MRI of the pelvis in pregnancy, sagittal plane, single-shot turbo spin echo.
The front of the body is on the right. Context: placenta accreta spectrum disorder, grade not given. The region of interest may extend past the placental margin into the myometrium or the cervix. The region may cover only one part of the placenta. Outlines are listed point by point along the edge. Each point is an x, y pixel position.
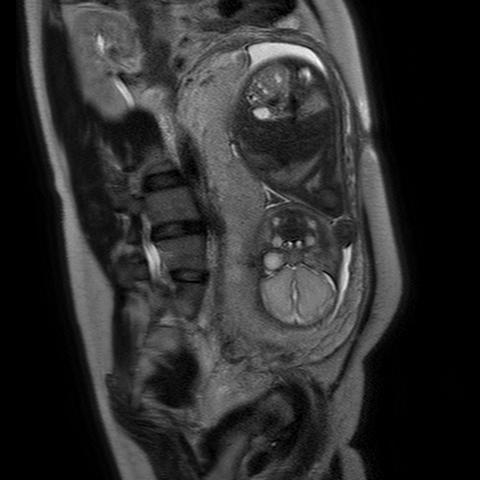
Region of interest for placenta accreta: outline (236, 37) (214, 49) (180, 78) (173, 100) (177, 118) (201, 155) (212, 208) (225, 229) (216, 287) (220, 332) (229, 333) (238, 343) (276, 350) (296, 341) (255, 314) (250, 296) (253, 276) (245, 260) (256, 228) (261, 193) (248, 170) (227, 149) (226, 109) (244, 58).
From top to bottom the region covers roughly 65% of the picture. It takes up about 6% of the picture's area.